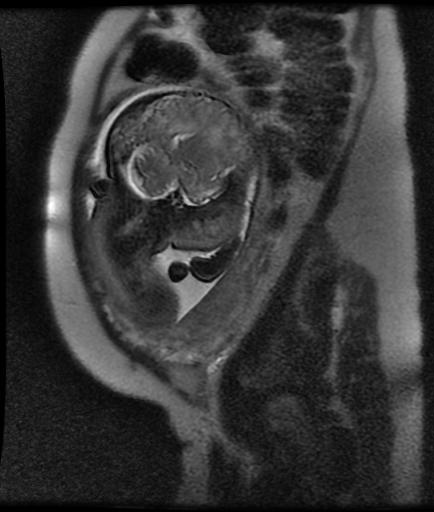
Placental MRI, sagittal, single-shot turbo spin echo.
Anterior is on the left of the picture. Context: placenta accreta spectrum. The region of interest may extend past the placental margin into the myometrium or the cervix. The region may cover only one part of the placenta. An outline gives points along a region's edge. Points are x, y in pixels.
The placental region of interest fills about 4% of the picture. At its thickest the region measures about 20% of its long extent.
Position of the placental region of interest: outline 266,152 268,240 255,286 236,327 217,352 197,366 175,367 131,350 109,320 107,301 142,326 178,324 230,268 247,238.